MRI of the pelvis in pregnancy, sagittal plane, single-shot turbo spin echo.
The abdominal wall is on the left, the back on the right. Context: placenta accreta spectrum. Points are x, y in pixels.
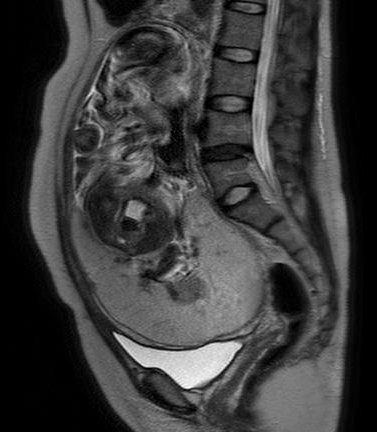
Position of the fetal trunk: (102, 217).
Position of the placenta: (123, 300) and (176, 331).
Position of the rectum or sigmoid colon: (293, 302).
Position of the subcutaneous fat: (317, 384).